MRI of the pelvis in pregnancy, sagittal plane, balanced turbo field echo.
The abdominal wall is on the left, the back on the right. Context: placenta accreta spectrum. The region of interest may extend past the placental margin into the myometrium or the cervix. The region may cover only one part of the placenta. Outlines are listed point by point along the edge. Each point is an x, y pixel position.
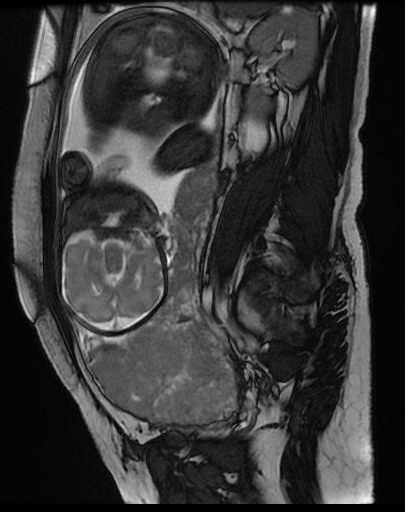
Position of the placental region of interest: outline 216,166 200,289 203,317 234,357 240,399 235,412 215,423 152,425 106,396 85,356 122,344 161,310 174,268 174,211 183,178.
At its thickest the region measures about 40% of its long extent. It takes up about 9% of the picture's area.